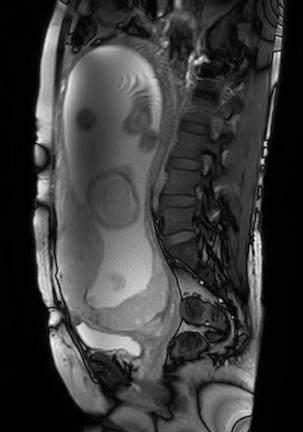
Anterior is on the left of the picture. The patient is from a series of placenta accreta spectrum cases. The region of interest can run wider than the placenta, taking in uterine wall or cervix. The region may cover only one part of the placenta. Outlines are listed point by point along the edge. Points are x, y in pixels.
MRI of the pelvis in pregnancy, sagittal plane, two sequences at about the same level.
Image 1, BTFE (balanced gradient echo): placental region of interest, outline (70, 198) (102, 241) (95, 280) (93, 286) (87, 286) (85, 294) (90, 310) (116, 308) (147, 289) (155, 268) (150, 248) (155, 243) (149, 224) (155, 228) (160, 249) (177, 283) (184, 316) (165, 345) (153, 343) (144, 335) (121, 335) (91, 327) (65, 305) (56, 279) (55, 261) (58, 224).
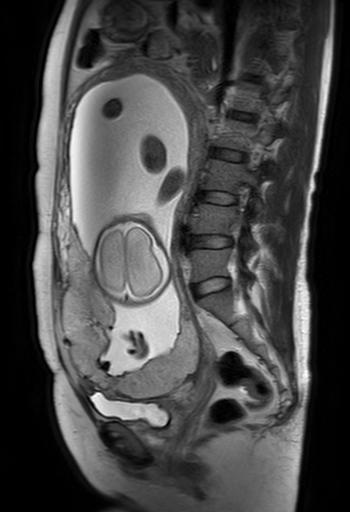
Image 2, single-shot fast spin echo: region of interest, outline (58, 210) (74, 230) (113, 317) (98, 360) (104, 371) (117, 378) (146, 370) (148, 362) (172, 349) (182, 304) (174, 266) (194, 310) (197, 330) (211, 351) (207, 390) (191, 412) (175, 411) (156, 401) (112, 399) (73, 362) (61, 321) (55, 234).